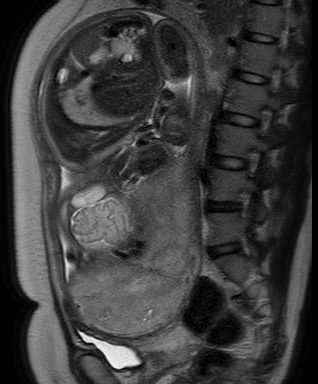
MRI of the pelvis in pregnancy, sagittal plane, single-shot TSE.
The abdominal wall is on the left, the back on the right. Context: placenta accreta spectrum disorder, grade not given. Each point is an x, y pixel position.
Maternal bowel: (217, 22).
Fetal trunk: (122, 46) and (111, 93).
Myometrium: (188, 177).
Subcutaneous fat: (34, 257).
Placenta: (136, 286).
Rectum or sigmoid colon: (206, 316).
Maternal bladder: (119, 359).